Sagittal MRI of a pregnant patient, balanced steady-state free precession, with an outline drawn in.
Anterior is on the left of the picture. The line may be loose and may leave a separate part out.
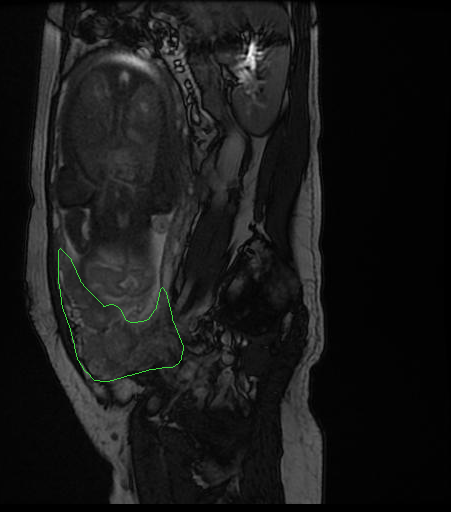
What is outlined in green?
The placenta accreta region of interest. It spans about 25% of the picture's height. It fills about 3% of the picture.